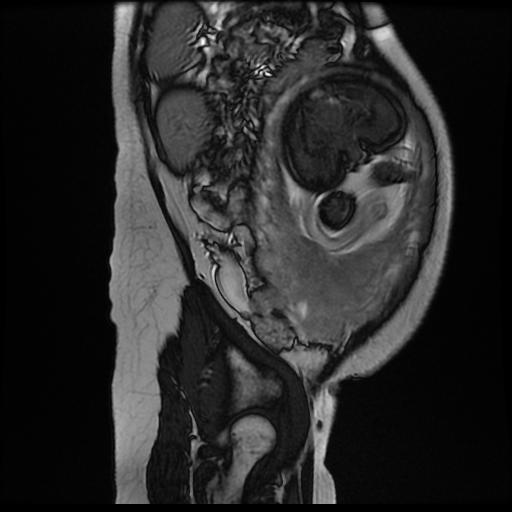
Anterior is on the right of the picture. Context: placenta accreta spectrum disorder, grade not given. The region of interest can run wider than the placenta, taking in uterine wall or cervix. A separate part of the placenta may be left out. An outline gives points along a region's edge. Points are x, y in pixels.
Sagittal MRI of the gravid uterus, balanced SSFP.
Position of the placenta accreta region of interest: outline 270,116 250,186 254,257 302,343 338,352 385,313 423,247 434,202 433,154 419,149 414,196 395,230 353,255 333,256 307,241 290,218.
- The region takes up about 7% of the picture's area.